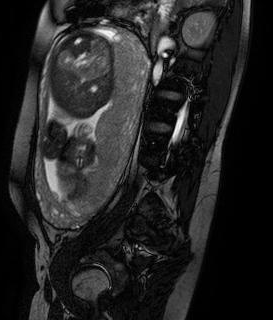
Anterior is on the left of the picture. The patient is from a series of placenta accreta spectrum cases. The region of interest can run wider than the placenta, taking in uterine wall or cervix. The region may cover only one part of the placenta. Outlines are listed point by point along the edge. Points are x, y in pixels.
Placental MRI, sagittal, balanced SSFP.
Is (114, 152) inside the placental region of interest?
Yes.
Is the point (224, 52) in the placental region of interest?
No.
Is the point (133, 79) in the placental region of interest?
Yes.
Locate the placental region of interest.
Placental region of interest: outline 121,26 131,30 141,41 150,58 150,74 134,147 129,155 125,174 107,202 86,222 69,203 89,194 89,170 97,171 99,145 96,129 99,120 112,109 114,101 117,74 114,40.